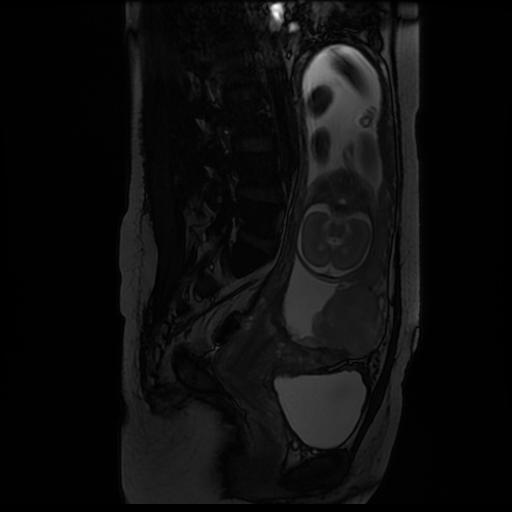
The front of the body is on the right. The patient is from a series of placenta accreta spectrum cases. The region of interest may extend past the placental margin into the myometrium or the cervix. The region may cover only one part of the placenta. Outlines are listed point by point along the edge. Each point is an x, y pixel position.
MRI of the pelvis in pregnancy, sagittal plane, balanced SSFP.
Position of the region of interest for placenta accreta: outline 300,168 275,272 253,296 234,327 218,365 229,384 259,384 271,381 279,373 296,376 301,372 326,372 341,362 367,356 376,348 388,324 386,296 396,227 392,198 383,182 378,195 376,238 360,281 331,294 314,318 317,334 302,339 285,331 281,301 290,268 304,182 305,170.
The region fills about 6% of the picture.